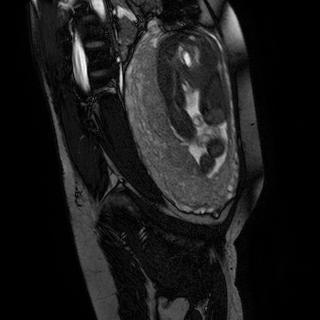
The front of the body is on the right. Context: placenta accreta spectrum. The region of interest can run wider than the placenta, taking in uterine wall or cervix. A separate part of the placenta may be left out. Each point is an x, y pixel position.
Sagittal MRI of the gravid uterus, balanced SSFP.
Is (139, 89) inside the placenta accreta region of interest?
Yes.
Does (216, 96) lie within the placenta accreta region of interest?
No, it is outside.
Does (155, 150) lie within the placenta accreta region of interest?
Yes, it is inside.